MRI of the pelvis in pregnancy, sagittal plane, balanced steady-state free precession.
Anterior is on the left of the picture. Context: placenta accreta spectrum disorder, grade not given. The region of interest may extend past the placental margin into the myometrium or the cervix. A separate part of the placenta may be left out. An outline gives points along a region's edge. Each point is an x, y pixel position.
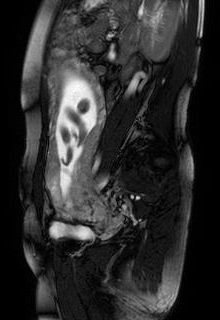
Position of the placental region of interest: outline (98, 124) (101, 129) (93, 154) (92, 182) (109, 209) (102, 232) (95, 232) (92, 224) (73, 217) (71, 221) (60, 218) (54, 210) (45, 181) (47, 146) (52, 137) (56, 145) (59, 189) (63, 202) (69, 193) (74, 166) (85, 141).
Measurements: The region spans about 35% of the picture's height.